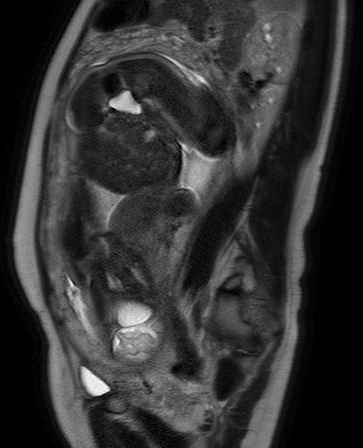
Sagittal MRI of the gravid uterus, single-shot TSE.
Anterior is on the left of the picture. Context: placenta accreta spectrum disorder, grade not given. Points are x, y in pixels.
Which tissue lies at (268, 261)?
Gluteal muscle.
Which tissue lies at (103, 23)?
Maternal bowel.
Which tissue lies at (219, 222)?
Iliopsoas muscle.
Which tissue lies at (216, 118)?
Fetal limb.
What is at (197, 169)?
Amniotic fluid.